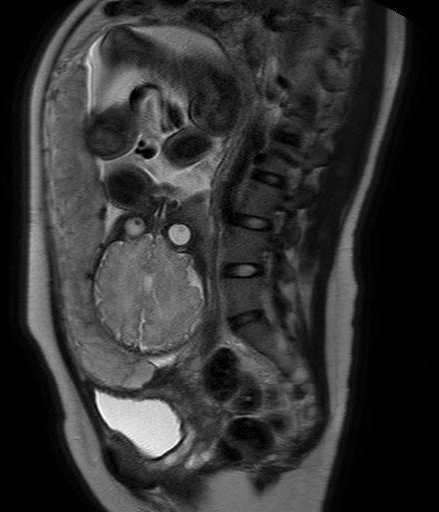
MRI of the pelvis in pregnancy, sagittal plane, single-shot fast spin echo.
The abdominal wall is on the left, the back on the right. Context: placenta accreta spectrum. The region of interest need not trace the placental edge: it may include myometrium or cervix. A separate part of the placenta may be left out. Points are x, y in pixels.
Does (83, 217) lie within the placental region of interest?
Yes, it lies within the region.
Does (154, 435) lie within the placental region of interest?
No, it lies outside the region.
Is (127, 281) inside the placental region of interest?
No, it lies outside the region.